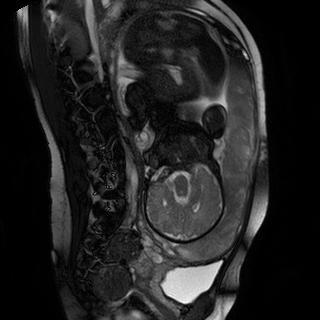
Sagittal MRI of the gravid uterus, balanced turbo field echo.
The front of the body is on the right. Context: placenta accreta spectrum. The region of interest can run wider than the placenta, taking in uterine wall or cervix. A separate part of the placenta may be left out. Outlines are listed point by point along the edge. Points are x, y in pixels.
Placenta accreta region of interest: outline (244, 73) (230, 75) (226, 96) (228, 128) (224, 172) (229, 206) (223, 221) (212, 233) (199, 241) (177, 248) (177, 256) (185, 263) (209, 262) (228, 252) (242, 227) (259, 143) (252, 84) (248, 74).
- The region spans about 60% of the picture's height.
- It fills about 5% of the picture.